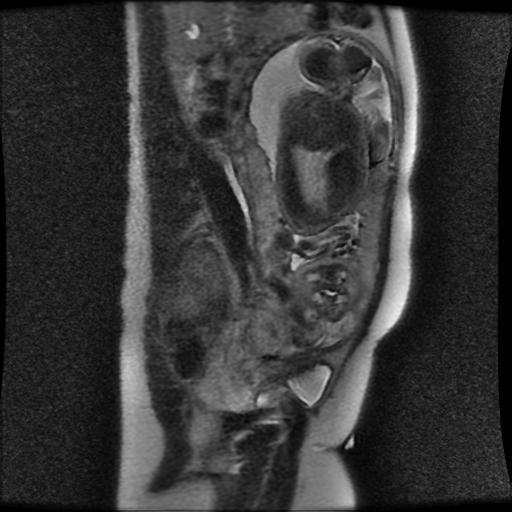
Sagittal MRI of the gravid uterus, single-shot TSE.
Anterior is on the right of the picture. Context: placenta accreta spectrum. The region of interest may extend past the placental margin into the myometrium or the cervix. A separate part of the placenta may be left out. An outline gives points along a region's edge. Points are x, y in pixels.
Placenta accreta region of interest: outline (240, 100) (230, 150) (257, 236) (258, 266) (220, 367) (230, 383) (249, 385) (282, 370) (297, 351) (287, 309) (277, 293) (277, 281) (287, 267) (291, 248) (263, 153).
Measurements: The region spans about 55% of the picture's height. It fills about 4% of the picture.